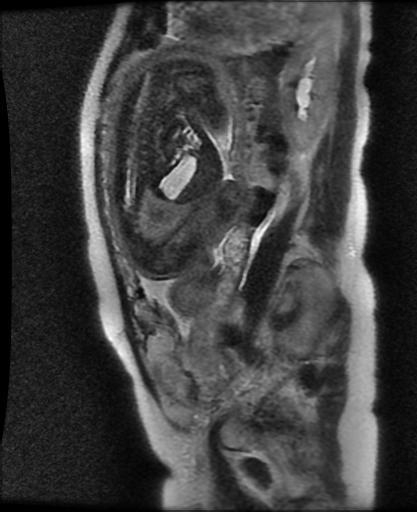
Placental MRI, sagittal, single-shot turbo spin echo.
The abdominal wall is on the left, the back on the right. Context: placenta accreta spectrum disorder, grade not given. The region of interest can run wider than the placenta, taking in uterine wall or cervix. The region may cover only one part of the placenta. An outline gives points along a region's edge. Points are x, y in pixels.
The placenta accreta region of interest fills about 4% of the picture.
{"placenta accreta region of interest": "outline 233,255 244,261 228,305 224,341 250,372 248,381 213,410 180,406 162,389 145,361 135,330 133,293 163,304 185,340 192,324 219,292"}